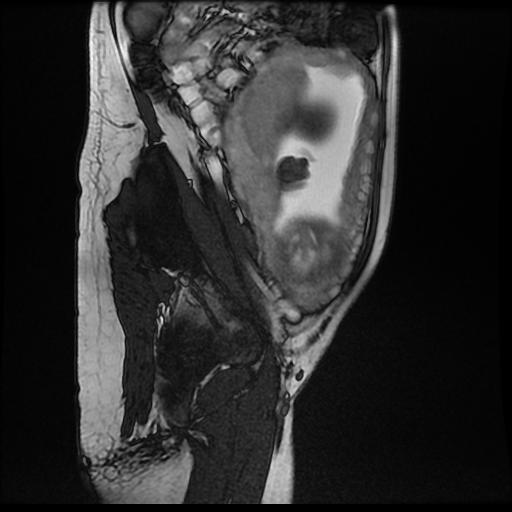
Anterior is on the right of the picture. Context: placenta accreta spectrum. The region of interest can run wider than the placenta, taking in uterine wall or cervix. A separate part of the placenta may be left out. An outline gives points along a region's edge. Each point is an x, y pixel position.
Placental MRI, sagittal, balanced steady-state free precession, slices from one side toward the other.
Image 1: region of interest for placenta accreta, outline (278, 46) (241, 85) (225, 113) (224, 124) (229, 180) (253, 232) (259, 262) (277, 198) (270, 173) (281, 134) (276, 120) (301, 91) (306, 72).
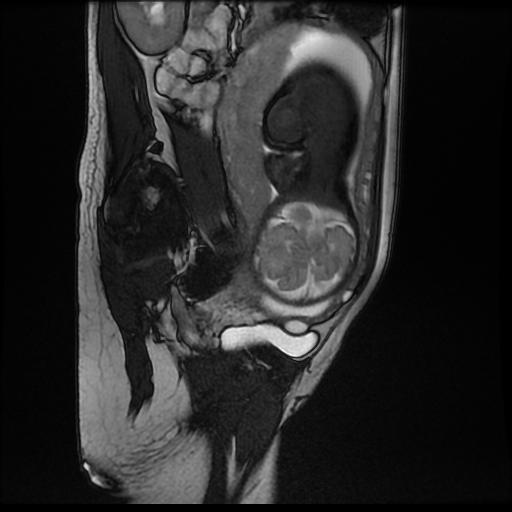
Image 2: region of interest, outline (290, 21) (268, 29) (245, 47) (223, 82) (215, 112) (222, 168) (238, 231) (233, 286) (251, 297) (260, 290) (247, 267) (253, 232) (271, 194) (259, 140) (260, 119) (300, 30).
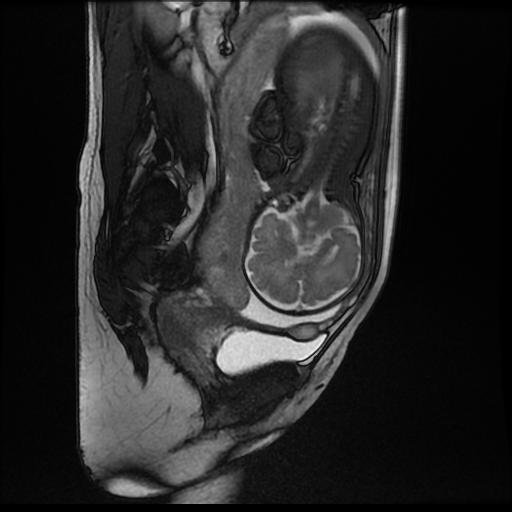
Image 3: region of interest, outline (284, 13) (258, 25) (231, 63) (215, 96) (219, 138) (217, 182) (203, 212) (194, 244) (203, 291) (230, 310) (243, 307) (247, 297) (240, 254) (248, 215) (260, 191) (250, 161) (250, 113) (283, 50).
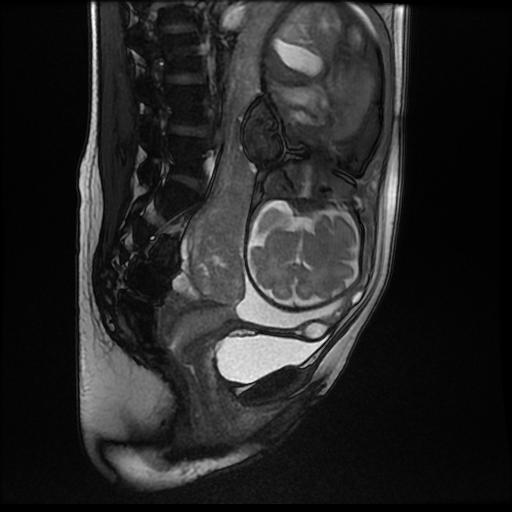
Image 4: region of interest, outline (267, 6) (258, 6) (241, 29) (223, 109) (220, 151) (202, 206) (187, 232) (191, 274) (202, 298) (175, 297) (161, 316) (160, 340) (184, 364) (241, 323) (233, 307) (243, 296) (238, 240) (252, 170) (238, 146) (236, 122) (257, 83) (257, 53) (272, 12).
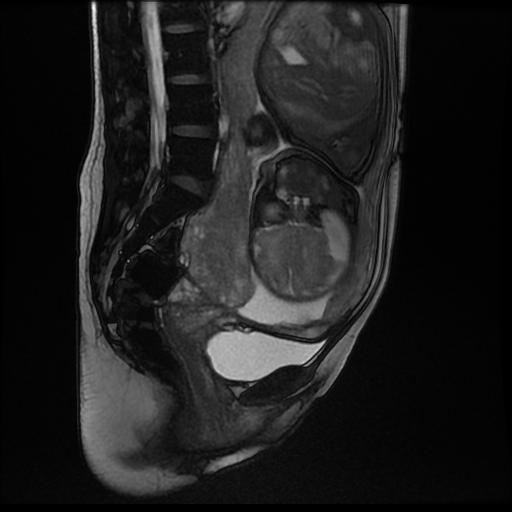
Image 5: region of interest, outline (259, 2) (250, 5) (218, 62) (230, 127) (206, 203) (184, 223) (178, 248) (182, 269) (200, 288) (205, 306) (165, 303) (164, 307) (167, 331) (180, 342) (199, 338) (220, 313) (245, 303) (252, 287) (246, 247) (250, 177) (240, 134) (252, 102) (250, 58) (262, 23).
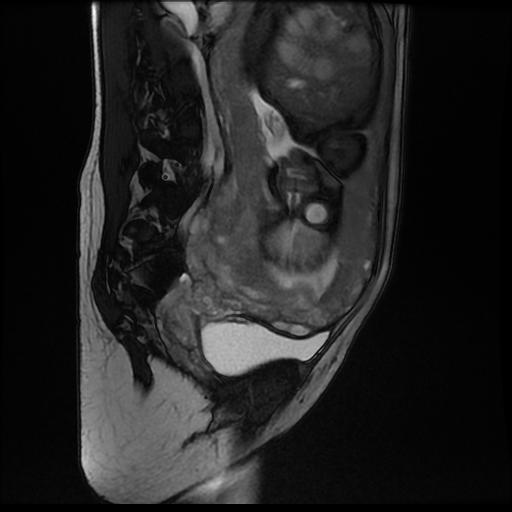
Image 6: region of interest, outline (241, 1) (211, 59) (213, 109) (226, 166) (221, 184) (200, 218) (188, 256) (189, 268) (194, 281) (215, 300) (248, 318) (299, 336) (335, 321) (362, 288) (377, 236) (382, 165) (371, 158) (349, 183) (341, 263) (321, 304) (306, 288) (278, 288) (255, 246) (259, 138) (255, 114) (241, 89) (236, 66) (240, 30) (250, 11).
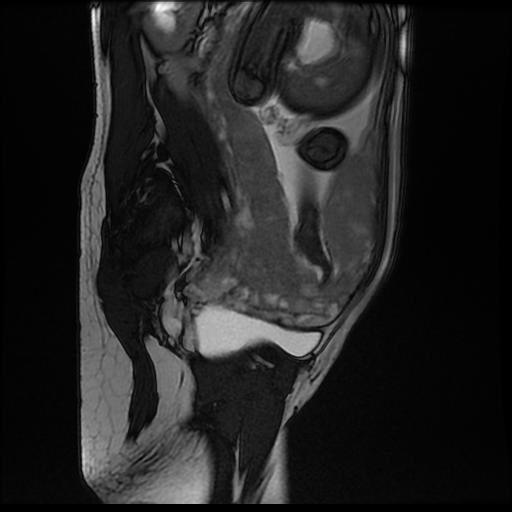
Image 7: region of interest, outline (226, 31) (206, 68) (205, 88) (233, 180) (235, 211) (215, 263) (221, 294) (238, 311) (291, 326) (321, 325) (336, 317) (373, 257) (379, 176) (360, 156) (343, 170) (324, 211) (334, 270) (327, 289) (320, 290) (310, 271) (290, 258) (275, 159) (258, 120) (227, 95) (224, 66) (233, 36).
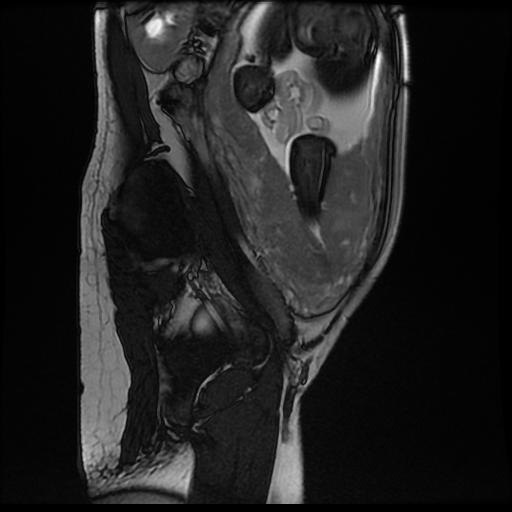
Image 8: region of interest, outline (237, 21) (230, 21) (209, 74) (204, 111) (207, 138) (249, 245) (295, 314) (305, 317) (334, 305) (354, 284) (372, 253) (384, 202) (386, 150) (384, 143) (373, 141) (353, 147) (334, 162) (320, 227) (326, 239) (325, 253) (300, 219) (286, 177) (228, 91) (229, 69) (239, 40).
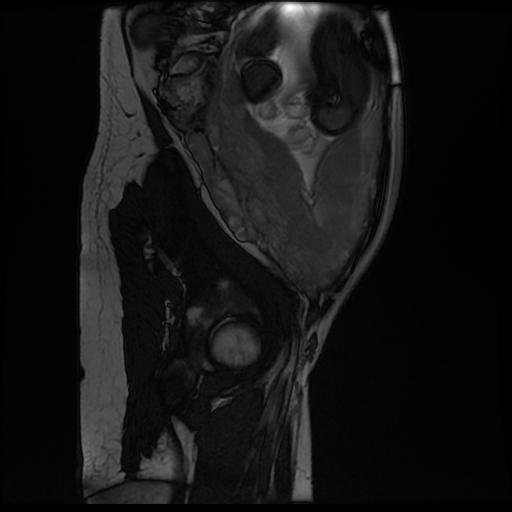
Image 9: region of interest, outline (229, 65) (205, 115) (206, 139) (253, 231) (310, 297) (344, 269) (370, 221) (380, 197) (382, 132) (357, 128) (329, 147) (312, 209) (298, 193) (294, 159) (282, 140) (256, 126).